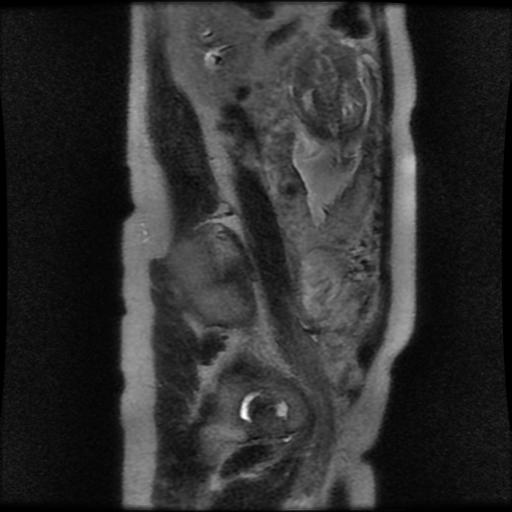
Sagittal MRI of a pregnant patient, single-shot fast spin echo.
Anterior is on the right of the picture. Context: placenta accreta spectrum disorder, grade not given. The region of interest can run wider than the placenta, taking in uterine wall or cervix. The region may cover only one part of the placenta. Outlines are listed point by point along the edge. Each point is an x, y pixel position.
Region of interest for placenta accreta: outline 274,123 264,158 304,321 314,339 329,344 358,337 379,289 378,171 365,154 317,229 291,155 294,136.
The region spans about 45% of the picture's height.